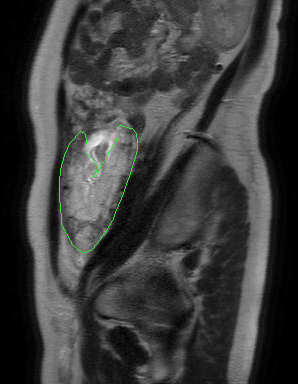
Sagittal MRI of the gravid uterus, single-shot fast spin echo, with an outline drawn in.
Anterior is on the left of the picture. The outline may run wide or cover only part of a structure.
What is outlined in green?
The placental region of interest. It spans about 30% of the picture's height.